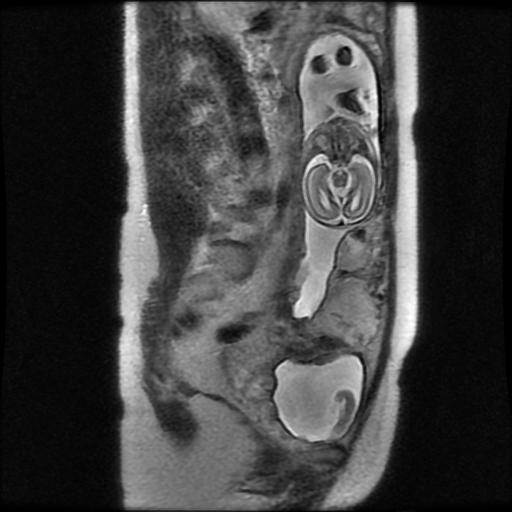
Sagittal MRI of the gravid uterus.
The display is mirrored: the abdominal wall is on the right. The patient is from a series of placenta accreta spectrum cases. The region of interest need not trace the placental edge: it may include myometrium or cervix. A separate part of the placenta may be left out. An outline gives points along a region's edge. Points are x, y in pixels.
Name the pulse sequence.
Single-shot TSE.
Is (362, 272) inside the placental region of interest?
Yes, it lies within the region.
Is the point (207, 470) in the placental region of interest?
No.
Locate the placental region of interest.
Placental region of interest: outline 297,200 268,304 223,357 239,387 258,385 276,361 318,364 355,352 374,337 389,310 384,219 345,235 324,303 306,319 290,317 303,258.